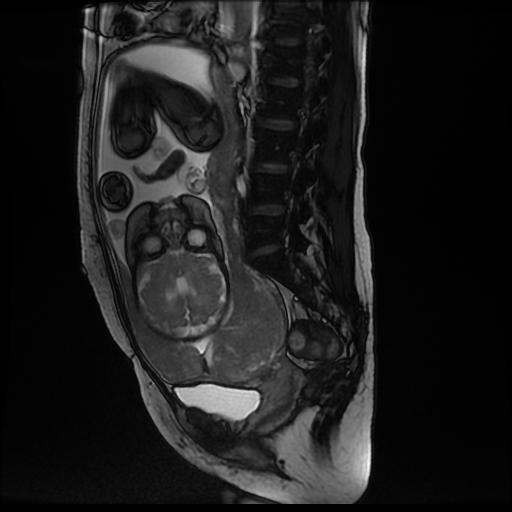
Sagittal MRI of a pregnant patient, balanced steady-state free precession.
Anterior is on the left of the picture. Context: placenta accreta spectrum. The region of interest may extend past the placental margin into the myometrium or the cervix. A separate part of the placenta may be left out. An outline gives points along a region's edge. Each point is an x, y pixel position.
From top to bottom the placental region of interest covers roughly 65% of the picture.
Placental region of interest: outline 211,63 226,70 243,121 244,147 235,178 241,256 247,267 278,290 288,317 286,357 302,378 296,393 287,400 274,399 254,387 210,380 172,384 159,376 136,344 118,279 117,265 125,270 134,311 146,328 182,347 192,346 202,353 215,330 230,319 235,303 228,239 209,183 214,149 227,129 213,88.